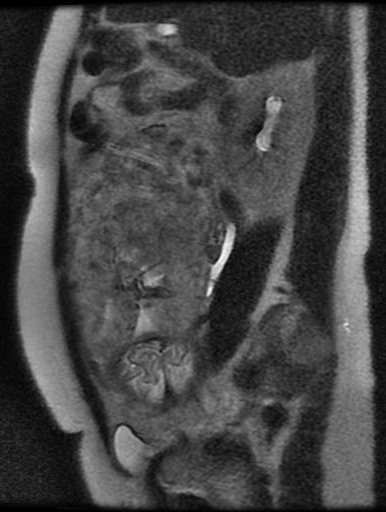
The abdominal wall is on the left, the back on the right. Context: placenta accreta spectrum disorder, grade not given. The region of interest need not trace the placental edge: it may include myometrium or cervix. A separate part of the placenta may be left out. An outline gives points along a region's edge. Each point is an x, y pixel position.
Placental MRI, sagittal, single-shot turbo spin echo.
The placenta accreta region of interest spans about 50% of the picture's height.
{"placenta accreta region of interest": "outline 133,130 179,130 195,138 216,173 221,226 206,257 198,318 178,330 157,317 168,264 137,251 119,257 116,276 136,308 122,358 108,377 78,326 74,225 78,189 93,154"}